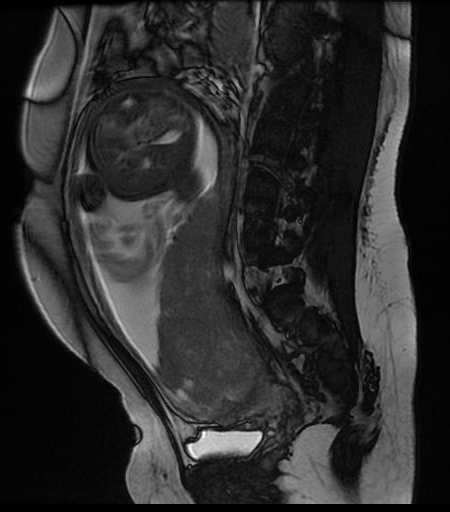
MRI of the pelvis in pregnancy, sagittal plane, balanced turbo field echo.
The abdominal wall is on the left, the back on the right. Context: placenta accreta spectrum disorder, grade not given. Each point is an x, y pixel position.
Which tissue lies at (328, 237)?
Paraspinal muscle.
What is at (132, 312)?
Amniotic fluid.
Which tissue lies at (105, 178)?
Fetal limb.
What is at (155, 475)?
Subcutaneous fat.
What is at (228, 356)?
Placenta.